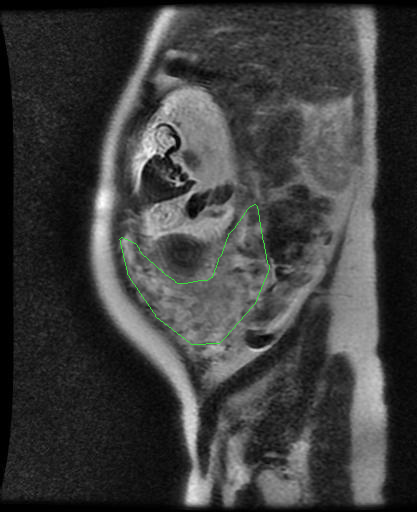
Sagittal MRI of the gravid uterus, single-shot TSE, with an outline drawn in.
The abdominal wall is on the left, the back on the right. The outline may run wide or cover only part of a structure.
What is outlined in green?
The placental region of interest. From top to bottom the region covers roughly 25% of the picture. It fills about 4% of the picture.